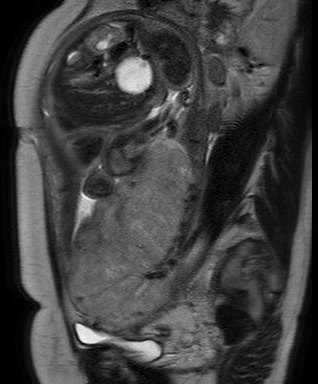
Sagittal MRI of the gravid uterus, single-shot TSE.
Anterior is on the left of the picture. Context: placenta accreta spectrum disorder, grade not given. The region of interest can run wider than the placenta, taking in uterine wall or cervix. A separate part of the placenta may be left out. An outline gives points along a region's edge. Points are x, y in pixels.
From top to bottom the placenta accreta region of interest covers roughly 50% of the picture. It fills about 14% of the picture.
Placenta accreta region of interest: outline (159, 140) (198, 149) (204, 160) (182, 257) (192, 299) (183, 312) (159, 323) (110, 326) (83, 314) (69, 299) (66, 276) (77, 226) (139, 170).